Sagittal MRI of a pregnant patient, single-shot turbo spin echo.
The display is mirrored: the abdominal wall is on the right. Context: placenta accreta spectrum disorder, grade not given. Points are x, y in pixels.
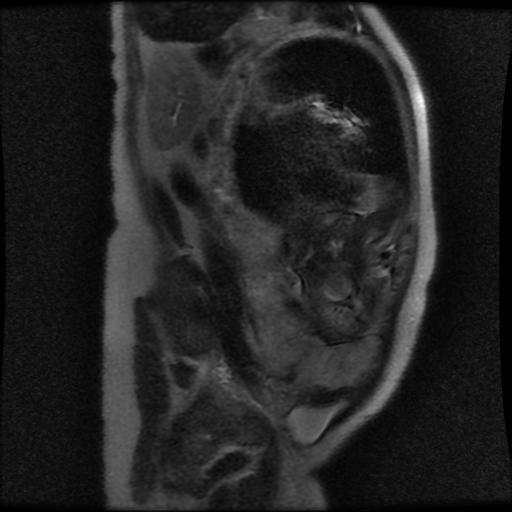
Position of the maternal bowel: (176, 28).
Position of the iliopsoas muscle: (220, 313).
Position of the placenta: (339, 356) and (288, 379).